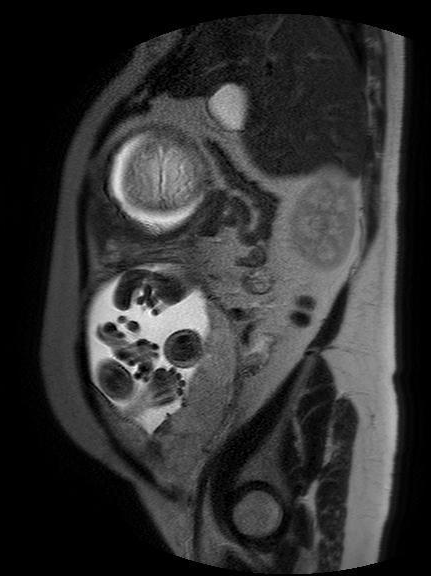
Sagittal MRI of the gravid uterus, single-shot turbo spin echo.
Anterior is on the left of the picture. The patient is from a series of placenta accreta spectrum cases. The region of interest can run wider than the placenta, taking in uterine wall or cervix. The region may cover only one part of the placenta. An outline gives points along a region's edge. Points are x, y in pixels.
Placenta accreta region of interest: outline 214,298 227,313 233,336 234,399 228,419 190,481 169,483 157,479 121,446 109,429 94,382 117,415 152,436 165,418 186,405 195,375 211,352 207,342.
- From top to bottom the region covers roughly 30% of the picture.
- It takes up about 4% of the picture's area.